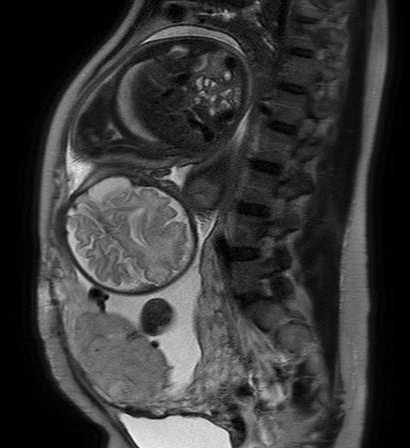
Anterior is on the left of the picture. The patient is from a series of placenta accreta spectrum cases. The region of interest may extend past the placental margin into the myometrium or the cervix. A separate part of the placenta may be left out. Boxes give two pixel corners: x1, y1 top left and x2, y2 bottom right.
MRI of the pelvis in pregnancy, sagittal plane, single-shot fast spin echo.
Position of the placental region of interest: box x1=63 y1=307 x2=166 y2=406.
Measurements: From top to bottom the region covers roughly 20% of the picture. It takes up about 4% of the picture's area.